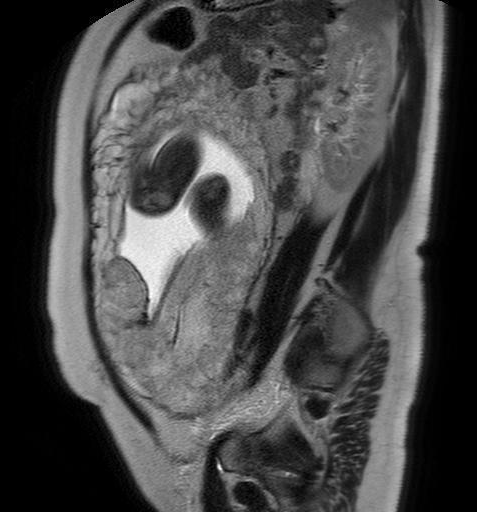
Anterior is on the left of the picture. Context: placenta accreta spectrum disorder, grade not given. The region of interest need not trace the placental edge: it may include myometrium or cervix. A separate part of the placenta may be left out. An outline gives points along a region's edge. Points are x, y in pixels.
MRI of the pelvis in pregnancy, sagittal plane, single-shot turbo spin echo (ssh-TSE).
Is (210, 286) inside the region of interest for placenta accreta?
Yes.
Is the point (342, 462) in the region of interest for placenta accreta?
No, it is outside.
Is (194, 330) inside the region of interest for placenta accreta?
Yes, it is inside.
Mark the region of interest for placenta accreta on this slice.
Region of interest for placenta accreta: outline (268, 191) (260, 268) (229, 343) (234, 375) (214, 406) (191, 416) (162, 409) (125, 379) (100, 340) (93, 280) (101, 252) (110, 247) (141, 273) (146, 314) (153, 318) (173, 267) (239, 223).